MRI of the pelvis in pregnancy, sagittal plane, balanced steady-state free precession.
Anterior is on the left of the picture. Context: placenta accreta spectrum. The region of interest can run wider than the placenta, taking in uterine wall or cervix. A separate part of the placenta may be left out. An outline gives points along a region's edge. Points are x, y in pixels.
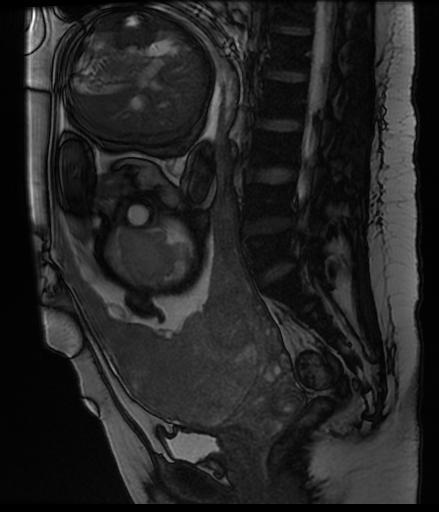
Placenta accreta region of interest: outline 222,137 234,142 241,254 275,323 302,394 286,423 268,438 254,440 175,422 147,409 127,392 52,252 56,240 63,239 83,282 109,317 149,328 168,340 181,338 185,323 205,313 215,275 217,147.
- The region takes up about 11% of the picture's area.